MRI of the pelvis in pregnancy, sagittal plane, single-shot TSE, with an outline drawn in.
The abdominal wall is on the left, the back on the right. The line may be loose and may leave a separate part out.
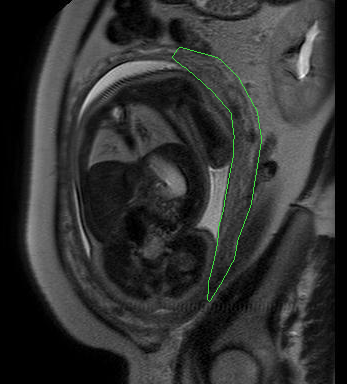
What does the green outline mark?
The region of interest for placenta accreta. From top to bottom the region covers roughly 65% of the picture. It is at most about 10% as thick as it is long.